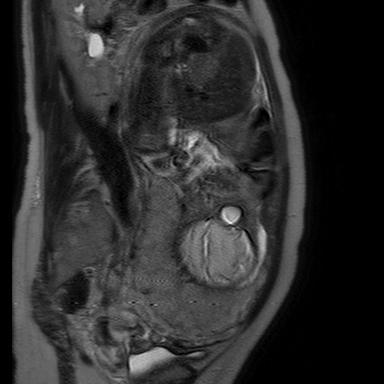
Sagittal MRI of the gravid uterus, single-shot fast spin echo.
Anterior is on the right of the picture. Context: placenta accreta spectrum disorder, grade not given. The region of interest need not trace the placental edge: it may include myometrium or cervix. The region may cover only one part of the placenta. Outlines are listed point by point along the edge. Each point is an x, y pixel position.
The region of interest for placenta accreta spans about 45% of the picture's height.
Region of interest for placenta accreta: outline (161, 178) (141, 179) (142, 215) (121, 282) (121, 298) (151, 329) (169, 339) (185, 345) (222, 340) (255, 307) (266, 255) (248, 287) (201, 289) (185, 282) (174, 271) (169, 254) (176, 196).